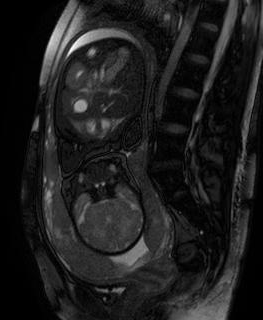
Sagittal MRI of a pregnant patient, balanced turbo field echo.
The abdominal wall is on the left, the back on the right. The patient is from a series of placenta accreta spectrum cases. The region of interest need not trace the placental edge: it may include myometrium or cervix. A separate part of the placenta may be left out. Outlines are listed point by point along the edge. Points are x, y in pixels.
Position of the placental region of interest: outline 47,123 56,152 57,191 76,240 116,264 128,267 149,251 145,241 148,208 128,161 135,153 147,148 146,169 149,178 172,220 173,239 167,260 175,263 176,275 165,287 157,292 144,292 135,284 95,284 76,277 61,263 46,237 42,209 43,130.
- From top to bottom the region covers roughly 55% of the picture.